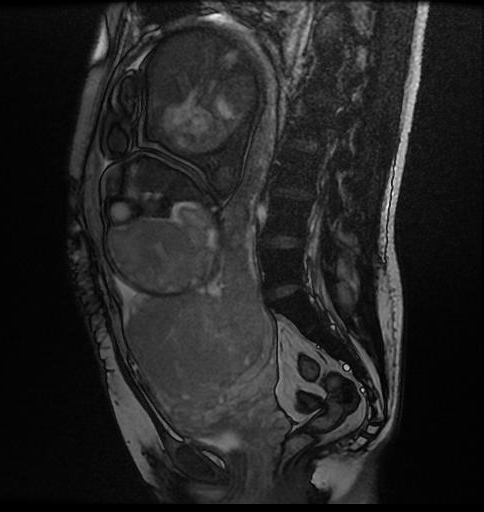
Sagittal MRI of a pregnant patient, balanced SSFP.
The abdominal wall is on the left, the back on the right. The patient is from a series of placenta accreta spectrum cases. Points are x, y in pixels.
Fetal limb: (233, 156).
Fetal brain: (146, 231).
Placenta: (145, 333).
Rectum or sigmoid colon: (345, 394).
Subcutaneous fat: (140, 428).